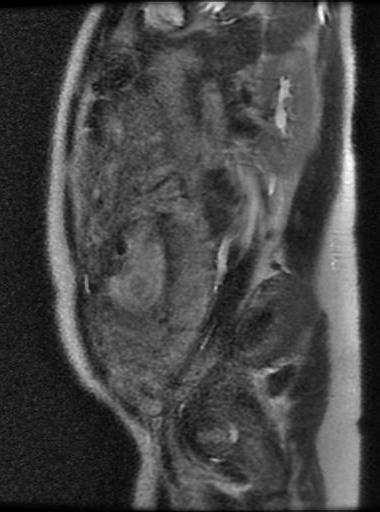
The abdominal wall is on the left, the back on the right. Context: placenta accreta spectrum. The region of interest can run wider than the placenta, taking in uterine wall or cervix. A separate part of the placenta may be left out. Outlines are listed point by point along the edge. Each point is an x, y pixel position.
Sagittal MRI of a pregnant patient, single-shot turbo spin echo, slices from one side toward the other.
Image 1: placental region of interest, outline 168,217 196,226 213,247 213,293 185,360 167,380 135,389 100,367 85,295 95,295 117,317 151,317 170,293 177,263.
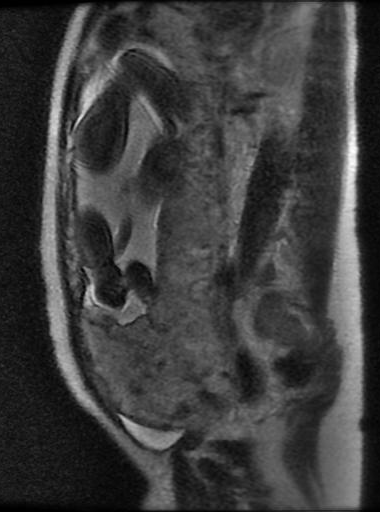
Image 2: region of interest, outline 213,94 227,185 227,320 237,383 230,401 205,418 165,427 109,408 80,317 134,320 149,309 158,291 168,189 194,148.
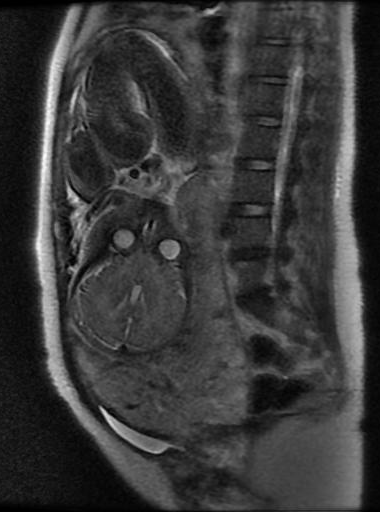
Image 3: region of interest, outline 199,174 220,202 221,253 246,387 246,417 227,440 176,440 129,426 87,383 69,331 114,360 140,360 173,348 185,324 191,283 189,240 174,200.
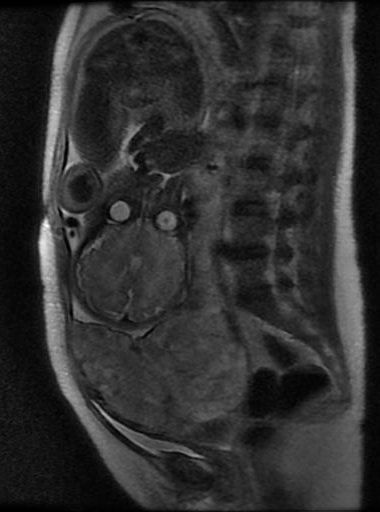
Image 4: region of interest, outline 225,156 221,288 242,345 245,377 234,439 222,452 191,449 117,418 65,347 68,317 143,337 173,315 189,293 197,175.
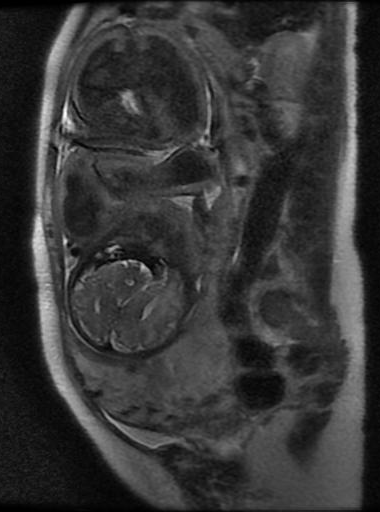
Image 5: region of interest, outline 227,189 237,213 228,251 218,270 216,296 219,327 231,352 230,412 218,427 197,431 162,433 133,428 108,415 88,396 72,368 65,323 103,356 147,359 160,353 176,339 201,301 203,273 211,264 216,243 214,204.
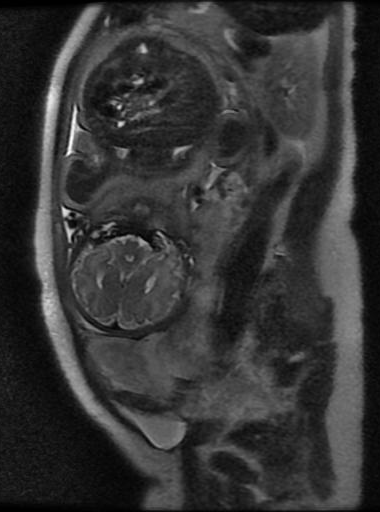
Image 6: region of interest, outline 225,181 242,186 246,197 215,299 210,373 190,395 154,415 130,407 100,380 86,356 85,334 141,338 174,324 191,297 198,205 208,187.
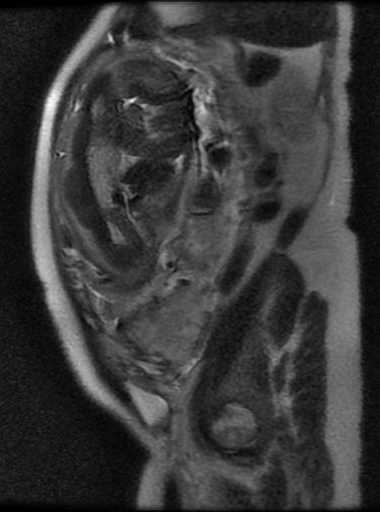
Image 7: region of interest, outline 236,153 248,193 244,218 200,344 180,372 151,378 100,348 101,327 130,319 165,286 169,255 197,219 212,219 222,206.